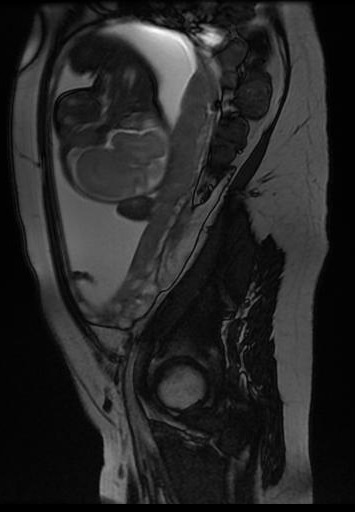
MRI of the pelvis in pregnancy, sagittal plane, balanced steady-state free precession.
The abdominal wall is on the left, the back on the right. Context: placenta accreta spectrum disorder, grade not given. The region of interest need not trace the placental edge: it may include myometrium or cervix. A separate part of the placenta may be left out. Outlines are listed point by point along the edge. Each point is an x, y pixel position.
Region of interest for placenta accreta: outline (203, 68) (215, 74) (219, 83) (220, 95) (212, 97) (211, 107) (219, 111) (218, 120) (190, 193) (189, 211) (160, 269) (153, 303) (127, 328) (98, 324) (108, 303) (125, 284) (161, 192) (173, 174) (175, 131) (182, 103) (194, 76).
The region spans about 50% of the picture's height. It takes up about 5% of the picture's area.